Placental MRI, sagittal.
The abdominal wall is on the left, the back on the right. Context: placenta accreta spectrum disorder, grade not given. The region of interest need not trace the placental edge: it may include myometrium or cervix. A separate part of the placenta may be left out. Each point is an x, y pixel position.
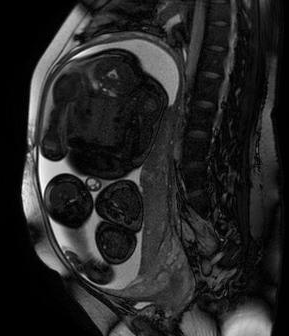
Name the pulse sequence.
Balanced steady-state free precession.
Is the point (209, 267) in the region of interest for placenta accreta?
No, it is outside.
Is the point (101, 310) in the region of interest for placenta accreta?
No, it lies outside the region.
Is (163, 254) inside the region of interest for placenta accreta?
Yes.